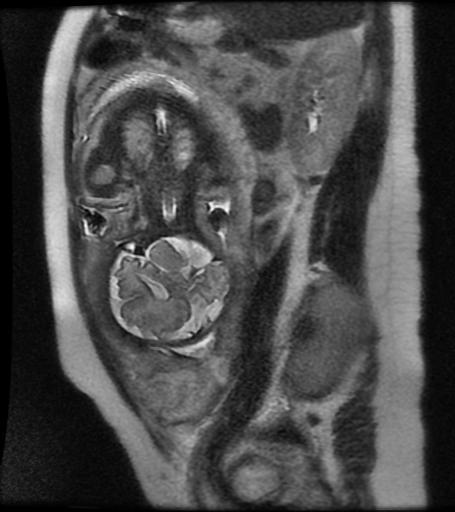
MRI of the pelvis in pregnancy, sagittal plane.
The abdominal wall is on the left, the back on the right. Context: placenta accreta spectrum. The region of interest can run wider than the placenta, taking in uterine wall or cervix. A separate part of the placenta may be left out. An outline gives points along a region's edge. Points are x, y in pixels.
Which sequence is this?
Single-shot fast spin echo.
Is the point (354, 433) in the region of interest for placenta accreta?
No, it lies outside the region.
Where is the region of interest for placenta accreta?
Region of interest for placenta accreta: outline 240,190 251,193 251,242 237,371 199,419 167,424 131,397 87,313 79,245 108,243 103,302 116,334 146,349 205,359 216,350 239,290 228,230 233,195.